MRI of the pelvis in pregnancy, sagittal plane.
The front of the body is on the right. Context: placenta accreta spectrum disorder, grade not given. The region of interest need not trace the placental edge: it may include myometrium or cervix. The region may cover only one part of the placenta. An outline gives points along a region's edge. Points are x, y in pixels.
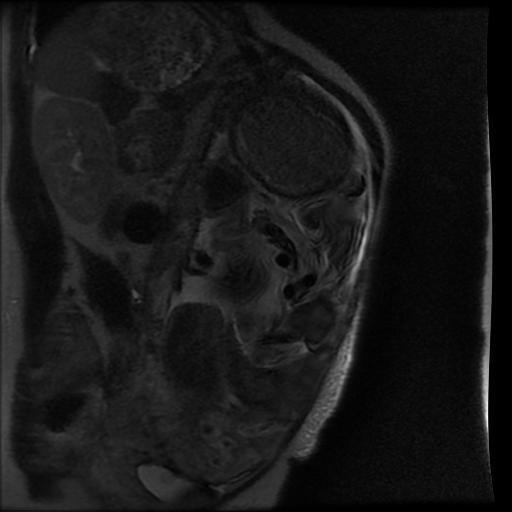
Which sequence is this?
Single-shot TSE.
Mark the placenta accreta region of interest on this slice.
Placenta accreta region of interest: outline 175,186 153,247 142,357 143,413 166,463 215,484 247,472 281,445 299,419 201,415 179,403 169,390 163,344 165,292 194,230 195,214 194,199.